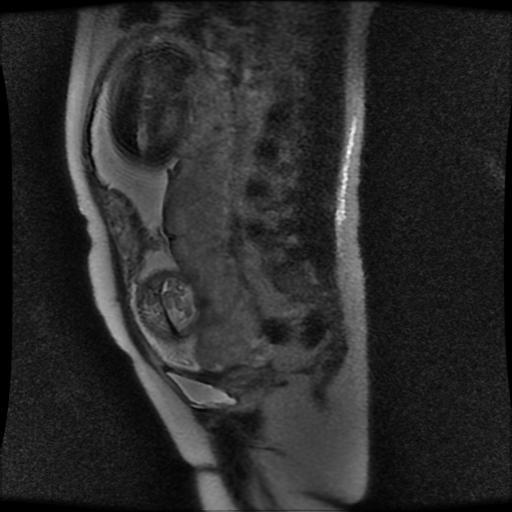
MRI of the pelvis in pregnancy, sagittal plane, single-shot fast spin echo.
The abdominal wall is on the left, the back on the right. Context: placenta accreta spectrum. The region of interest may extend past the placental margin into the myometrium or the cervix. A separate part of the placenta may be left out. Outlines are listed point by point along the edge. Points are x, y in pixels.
Region of interest for placenta accreta: outline 205,69 229,84 238,131 230,217 273,374 269,382 240,389 211,381 194,355 208,303 165,231 168,185 193,133.
Measurements: The region fills about 7% of the picture. It spans about 60% of the picture's height.